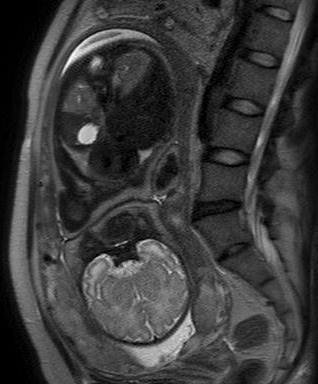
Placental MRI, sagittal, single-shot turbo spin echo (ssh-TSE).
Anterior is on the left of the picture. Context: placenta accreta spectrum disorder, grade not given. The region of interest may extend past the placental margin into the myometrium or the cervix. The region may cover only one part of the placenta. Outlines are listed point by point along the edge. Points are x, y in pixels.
The region of interest for placenta accreta spans about 50% of the picture's height.
{"region of interest for placenta accreta": "outline 182,186 187,191 187,220 200,238 227,294 225,333 221,345 231,363 224,376 215,383 106,376 82,362 64,338 45,300 58,246 63,268 92,331 126,353 143,369 175,362 195,332 194,305 198,296 185,243 163,215 166,196"}